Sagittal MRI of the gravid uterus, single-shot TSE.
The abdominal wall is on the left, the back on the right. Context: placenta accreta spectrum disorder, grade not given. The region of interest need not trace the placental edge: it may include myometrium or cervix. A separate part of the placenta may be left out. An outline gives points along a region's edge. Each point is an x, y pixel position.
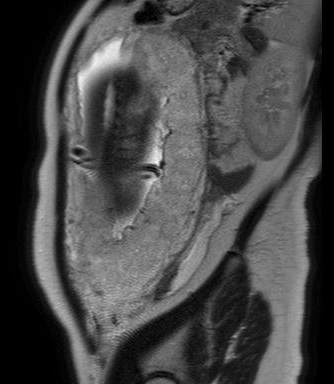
The placenta accreta region of interest takes up about 16% of the picture's area.
Placenta accreta region of interest: outline 136,27 176,33 194,48 206,89 207,182 192,237 148,297 132,313 101,317 80,302 66,274 66,169 67,162 96,187 111,234 120,241 163,171 165,144 172,131 164,110 169,94 147,83 133,61.